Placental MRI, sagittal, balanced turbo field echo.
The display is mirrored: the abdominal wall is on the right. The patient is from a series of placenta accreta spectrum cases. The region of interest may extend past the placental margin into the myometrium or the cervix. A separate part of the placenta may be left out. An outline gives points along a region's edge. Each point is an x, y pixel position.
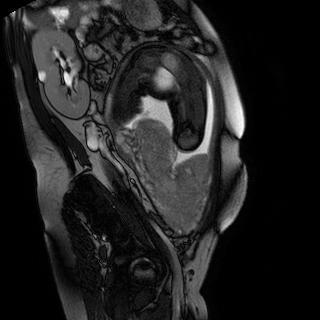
- The region of interest for placenta accreta fills about 6% of the picture.
- It spans about 35% of the picture's height.
Region of interest for placenta accreta: outline 153,120 142,120 133,130 113,126 118,153 137,172 167,223 178,233 190,232 207,202 211,151 172,169 170,137 166,128.